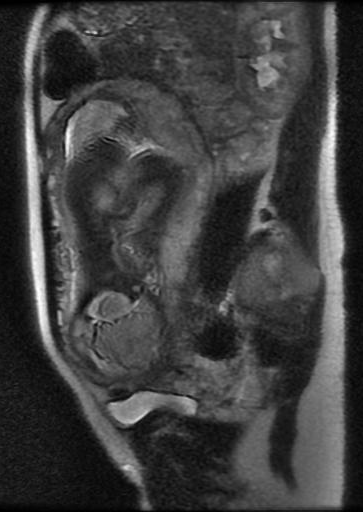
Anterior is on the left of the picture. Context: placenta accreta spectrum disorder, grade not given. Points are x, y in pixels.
Sagittal MRI of the gravid uterus, single-shot turbo spin echo (ssh-TSE).
Position of the maternal bowel: (217, 42), (71, 67) and (240, 120).
Position of the paraspinal muscle: (292, 199).
Position of the placenta: (175, 246).
Position of the rectum or sigmoid colon: (218, 339).
Position of the subcutaneous fat: (321, 394) and (309, 460).